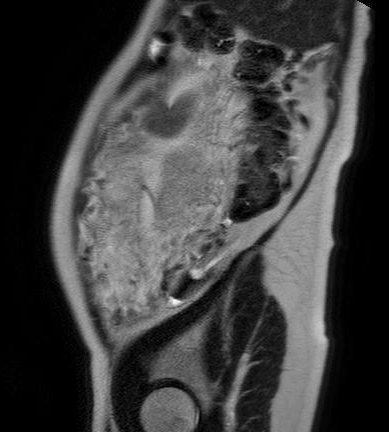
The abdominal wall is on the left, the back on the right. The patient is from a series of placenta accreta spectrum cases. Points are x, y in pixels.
MRI of the pelvis in pregnancy, sagittal plane, single-shot turbo spin echo (ssh-TSE).
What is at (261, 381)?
Gluteal muscle.
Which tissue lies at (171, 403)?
Femoral head.
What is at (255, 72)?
Maternal bowel.
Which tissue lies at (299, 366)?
Subcutaneous fat.
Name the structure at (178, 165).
Placenta.